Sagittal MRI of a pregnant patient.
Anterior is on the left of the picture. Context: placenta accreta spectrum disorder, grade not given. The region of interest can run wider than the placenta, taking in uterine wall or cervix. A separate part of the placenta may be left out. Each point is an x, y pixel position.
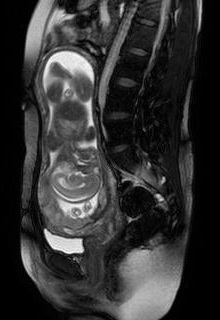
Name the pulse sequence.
Balanced turbo field echo.
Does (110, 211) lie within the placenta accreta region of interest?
Yes.